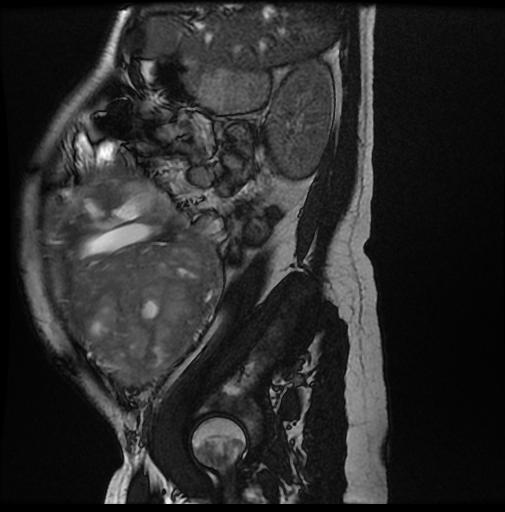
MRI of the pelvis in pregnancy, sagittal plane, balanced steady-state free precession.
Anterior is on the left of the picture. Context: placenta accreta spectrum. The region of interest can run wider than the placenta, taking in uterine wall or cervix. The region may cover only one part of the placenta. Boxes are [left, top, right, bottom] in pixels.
Position of the placental region of interest: box [50, 230, 222, 390].
- The region fills about 7% of the picture.